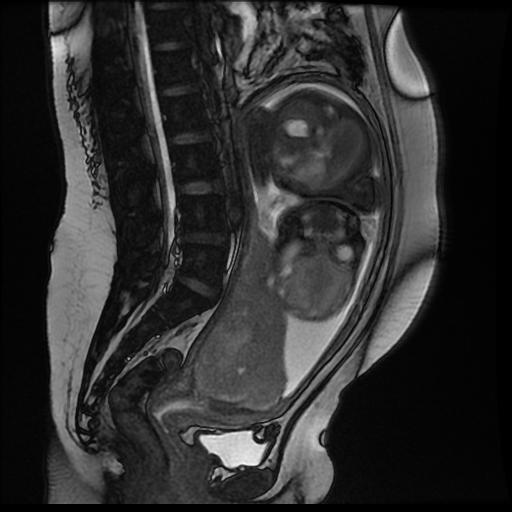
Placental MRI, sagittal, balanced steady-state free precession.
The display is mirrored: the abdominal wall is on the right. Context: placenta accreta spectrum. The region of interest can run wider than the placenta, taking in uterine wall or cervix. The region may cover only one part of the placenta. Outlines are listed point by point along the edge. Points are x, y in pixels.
{"placental region of interest": "outline 243,227 220,305 174,377 156,384 147,398 147,415 168,435 195,425 259,424 281,413 282,315 265,285 267,240"}
The region is at most about 45% as thick as it is long.